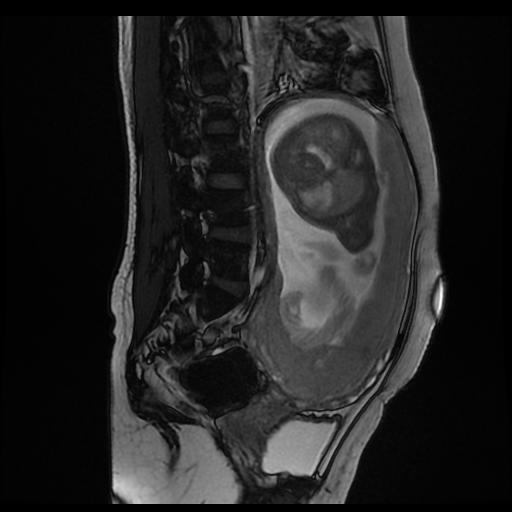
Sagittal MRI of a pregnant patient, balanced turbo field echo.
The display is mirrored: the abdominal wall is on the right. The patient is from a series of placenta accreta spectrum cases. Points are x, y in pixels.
Position of the maternal vertebral body: (205, 43) and (226, 256).
Position of the placenta: (303, 375).
Position of the cervix: (264, 417).
Position of the subcutaneous fat: (143, 447).